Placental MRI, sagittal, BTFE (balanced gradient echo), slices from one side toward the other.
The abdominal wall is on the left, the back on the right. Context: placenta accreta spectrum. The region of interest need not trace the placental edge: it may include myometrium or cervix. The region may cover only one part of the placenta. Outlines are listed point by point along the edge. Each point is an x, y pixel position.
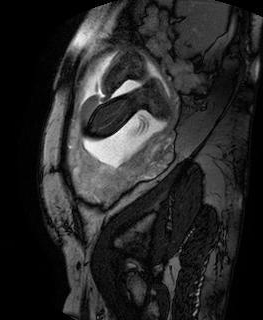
Image 1: placental region of interest, outline 169,127 154,147 145,173 108,209 87,202 75,192 67,156 76,143 95,160 114,168 134,156 152,135.
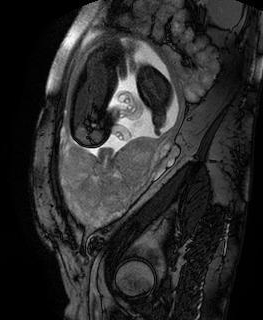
Image 2: region of interest, outline 173,128 161,163 118,220 100,229 85,229 76,223 62,198 57,168 62,152 77,146 100,162 107,162 131,140 157,140.
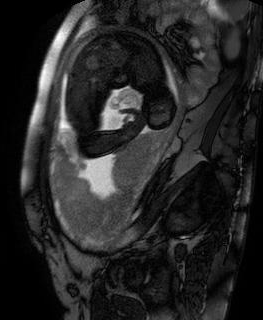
Image 3: region of interest, outline 170,133 171,140 132,211 120,244 92,249 73,242 53,214 48,171 52,141 75,166 73,176 86,182 87,193 98,202 119,194 116,162 126,145 140,136.
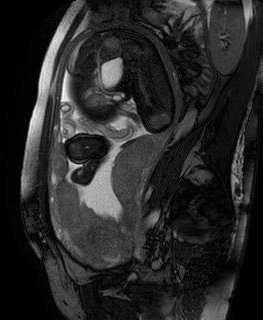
Image 4: region of interest, outline 54,127 58,142 64,145 67,165 63,181 74,189 77,207 83,205 98,219 105,221 107,217 115,224 126,207 114,191 111,176 124,146 166,135 142,192 140,251 120,266 94,269 78,261 62,247 53,230 47,186.
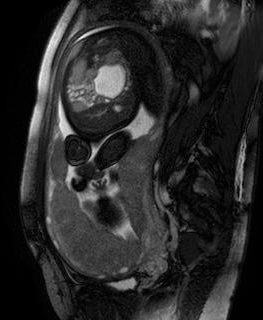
Image 5: region of interest, outline 55,125 62,143 63,180 77,207 92,220 93,231 103,231 126,243 140,239 123,203 118,165 133,142 164,130 152,182 166,229 159,256 108,281 76,271 59,254 46,230 44,208 48,137.
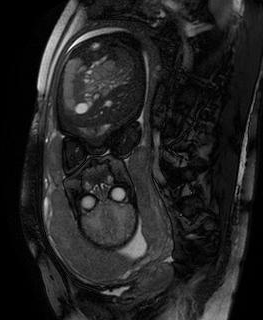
Image 6: region of interest, outline 56,134 64,197 81,238 134,262 145,257 148,247 128,164 137,149 153,144 153,178 170,216 173,236 170,252 157,261 171,268 167,283 144,289 131,279 99,287 83,282 65,266 45,232 42,202 45,143.
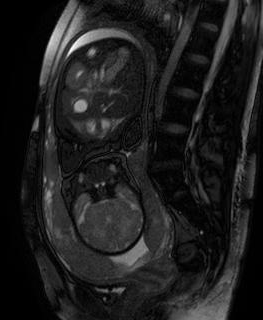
Image 7: region of interest, outline 47,123 56,152 57,191 76,240 116,264 128,267 149,251 145,241 148,208 128,161 135,153 147,148 146,169 149,178 172,220 173,239 167,260 175,263 176,275 165,287 157,292 144,292 135,284 95,284 76,277 61,263 46,237 42,209 43,130.
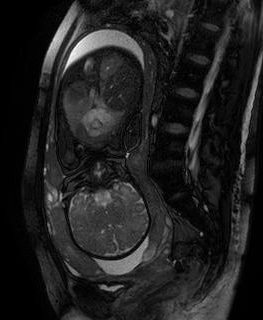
Image 8: region of interest, outline 51,130 55,130 55,155 61,173 57,197 62,206 68,237 107,275 115,276 134,272 149,245 152,214 147,194 128,163 129,155 146,136 147,175 170,220 170,246 165,259 172,274 166,283 153,287 136,282 96,281 70,272 50,240 43,204 43,163 47,136.
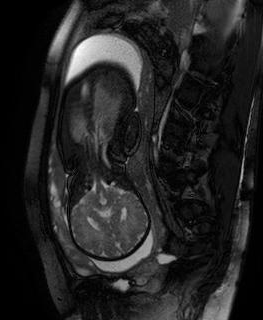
Image 9: region of interest, outline 143,51 150,62 155,80 152,129 147,144 148,171 164,221 164,241 149,260 115,280 107,279 97,272 90,275 78,273 51,226 46,191 51,145 64,171 62,221 79,254 88,256 99,270 124,273 139,264 154,247 156,235 152,219 127,164 140,147 143,133 138,97.